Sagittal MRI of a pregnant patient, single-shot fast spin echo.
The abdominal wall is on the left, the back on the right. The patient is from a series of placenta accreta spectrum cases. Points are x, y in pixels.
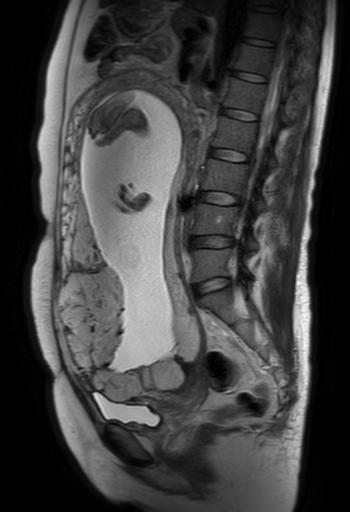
Maternal vertebral body: (231, 38).
Maternal bowel: (103, 44) and (192, 66).
Amniotic fluid: (132, 167), (113, 224) and (147, 321).
Cervix: (192, 386).